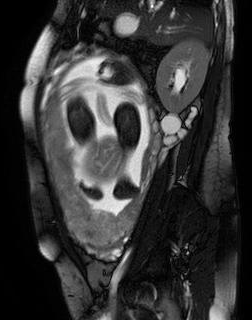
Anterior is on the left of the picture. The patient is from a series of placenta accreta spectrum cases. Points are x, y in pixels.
Placental MRI, sagittal, balanced SSFP.
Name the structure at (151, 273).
Iliopsoas muscle.
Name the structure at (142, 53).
Maternal bowel.
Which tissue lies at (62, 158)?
Placenta.
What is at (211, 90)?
Paraspinal muscle.